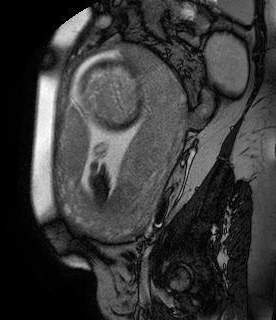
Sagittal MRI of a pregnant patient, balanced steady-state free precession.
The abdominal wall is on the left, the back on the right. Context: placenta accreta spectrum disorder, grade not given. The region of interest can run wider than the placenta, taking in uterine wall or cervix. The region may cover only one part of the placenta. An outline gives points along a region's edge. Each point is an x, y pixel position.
Position of the placenta accreta region of interest: outline 125,41 152,49 174,70 186,94 188,124 151,221 140,237 114,245 71,227 60,214 54,195 53,158 62,113 73,108 86,139 77,180 85,199 99,208 117,187 125,152 147,122 149,111 143,79 119,53.
- The region spans about 65% of the picture's height.
- It fills about 15% of the picture.